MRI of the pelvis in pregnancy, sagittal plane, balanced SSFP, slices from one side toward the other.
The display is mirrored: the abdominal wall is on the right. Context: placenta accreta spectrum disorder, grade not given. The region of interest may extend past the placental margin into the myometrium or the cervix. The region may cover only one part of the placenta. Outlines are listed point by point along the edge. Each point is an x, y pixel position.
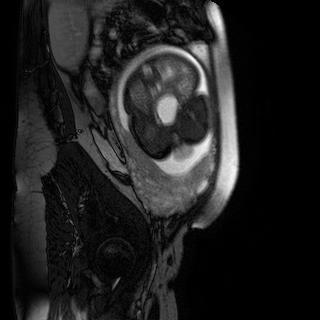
Image 1: placental region of interest, outline 120,126 114,127 135,190 145,210 154,216 166,217 172,212 181,212 205,190 216,164 212,151 191,172 173,178 157,169 138,149 128,132.
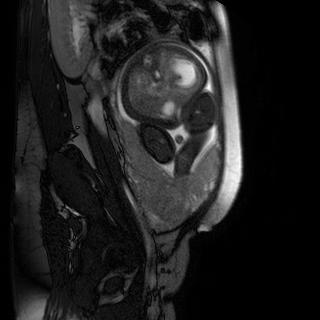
Image 2: region of interest, outline 122,120 115,121 125,155 124,171 130,188 143,209 147,222 156,231 168,229 192,213 218,180 217,143 210,148 194,174 177,179 170,177 150,160 131,128.
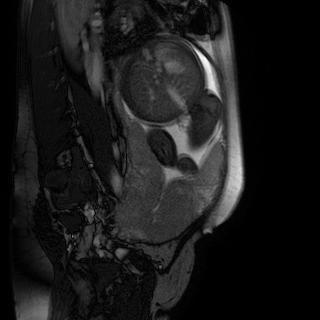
Image 3: region of interest, outline 130,121 122,121 128,163 112,235 153,244 182,233 203,212 219,188 222,146 220,142 214,147 194,178 171,181 154,212 163,172 138,125.
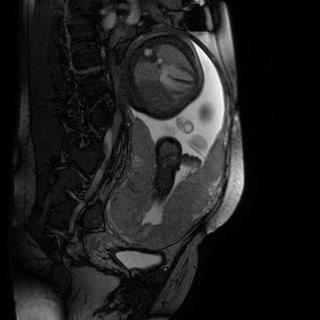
Image 4: region of interest, outline 129,116 126,154 121,174 107,202 104,231 84,232 83,243 88,252 113,248 163,248 186,235 219,198 224,172 224,133 217,139 205,168 185,179 177,188 163,210 164,220 155,226 140,227 140,220 151,203 154,152 146,126.
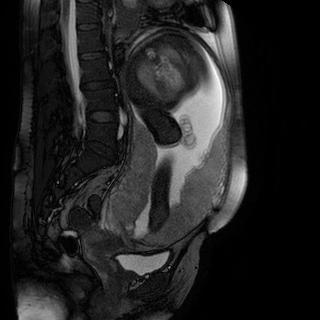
Image 5: region of interest, outline 129,114 126,153 120,173 105,193 103,225 84,233 81,241 84,258 91,264 102,262 121,252 154,251 171,244 191,232 212,213 224,190 228,167 226,123 222,124 204,164 186,177 181,190 182,205 174,207 172,219 166,222 163,229 135,240 132,237 134,220 148,199 156,153 148,132.
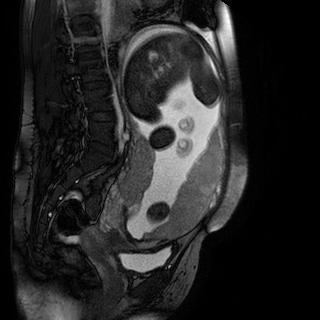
Image 6: region of interest, outline 131,120 130,149 107,191 99,223 80,233 81,246 89,254 96,256 149,249 185,234 217,199 225,171 226,148 217,123 209,149 194,162 188,181 181,187 171,220 144,234 139,241 135,240 125,229 125,220 139,208 139,200 147,186 152,168 153,152.
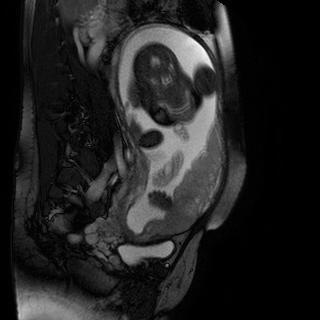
Image 7: region of interest, outline 216,122 209,138 208,150 192,162 192,169 183,178 182,186 178,186 175,191 175,203 165,220 155,219 141,232 134,234 124,221 125,213 132,201 145,192 147,175 147,162 137,151 122,197 109,210 108,227 119,238 130,242 159,240 189,228 205,211 216,197 224,171 222,136.
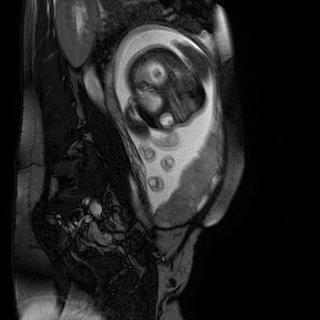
Image 8: region of interest, outline 211,133 200,155 185,170 181,187 155,216 156,225 181,225 210,198 223,164 220,140.
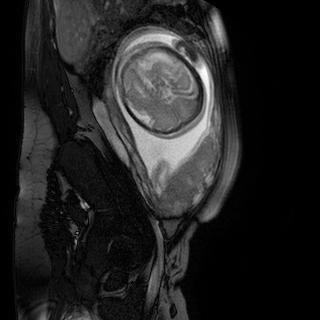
Image 9: region of interest, outline 211,134 206,134 194,158 185,164 153,202 155,212 160,216 179,214 205,193 216,174 220,154 215,136.
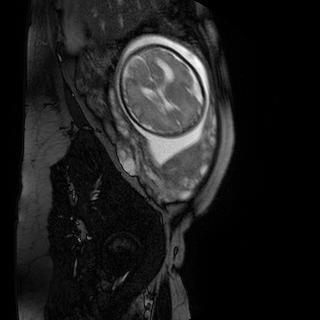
Image 10: region of interest, outline 203,140 171,157 155,174 155,195 162,205 164,201 186,199 202,179 212,162 215,144.